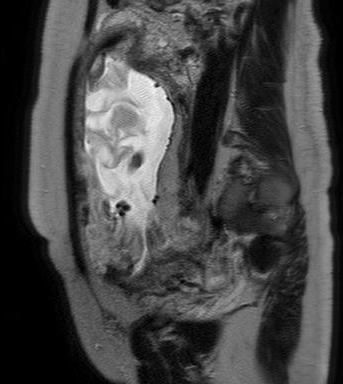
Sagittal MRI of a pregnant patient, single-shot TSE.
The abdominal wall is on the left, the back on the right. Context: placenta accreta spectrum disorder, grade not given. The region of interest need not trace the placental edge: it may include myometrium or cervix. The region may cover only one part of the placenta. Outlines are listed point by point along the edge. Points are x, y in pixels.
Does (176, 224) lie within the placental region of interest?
Yes.
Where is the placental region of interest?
Placental region of interest: outline (182, 111) (189, 115) (186, 165) (192, 186) (212, 210) (209, 251) (206, 264) (185, 292) (150, 297) (111, 283) (89, 264) (78, 146) (98, 172) (111, 214) (127, 216) (140, 230) (143, 251) (132, 263) (137, 274) (148, 261) (147, 217) (158, 197) (160, 168).